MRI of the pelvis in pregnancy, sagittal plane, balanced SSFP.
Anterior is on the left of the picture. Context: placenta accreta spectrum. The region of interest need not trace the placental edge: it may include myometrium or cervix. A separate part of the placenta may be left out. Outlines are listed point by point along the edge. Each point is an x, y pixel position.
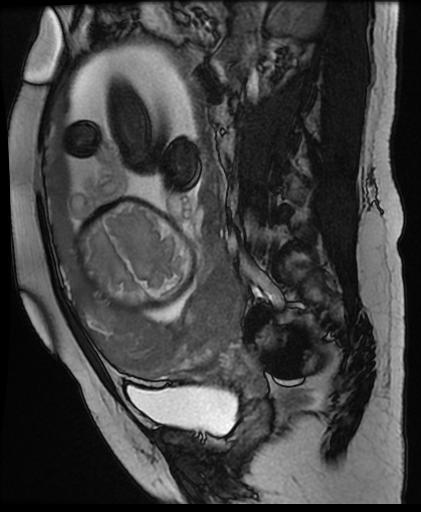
- The region of interest for placenta accreta takes up about 10% of the picture's area.
Region of interest for placenta accreta: outline 63,87 69,236 93,287 141,317 175,322 194,296 198,271 191,218 205,165 202,115 213,131 226,196 224,234 229,260 245,292 237,320 240,344 261,367 260,390 240,396 230,383 198,385 189,379 128,376 105,362 82,330 58,268 42,173 47,135.